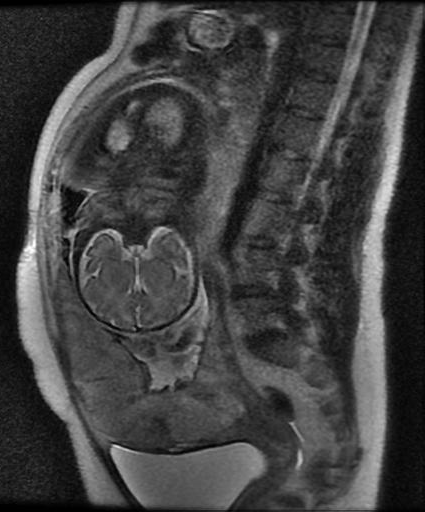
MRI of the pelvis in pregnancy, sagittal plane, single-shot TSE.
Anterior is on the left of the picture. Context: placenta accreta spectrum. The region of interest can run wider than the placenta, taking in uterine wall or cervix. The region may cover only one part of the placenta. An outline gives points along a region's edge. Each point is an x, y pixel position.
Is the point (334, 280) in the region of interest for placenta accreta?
No.
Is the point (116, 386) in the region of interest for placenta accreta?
Yes, it is inside.
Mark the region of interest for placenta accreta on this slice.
Region of interest for placenta accreta: outline 59,261 86,313 139,361 150,390 181,390 192,380 218,314 243,379 293,430 287,449 241,441 183,451 143,449 97,433 62,353 52,277.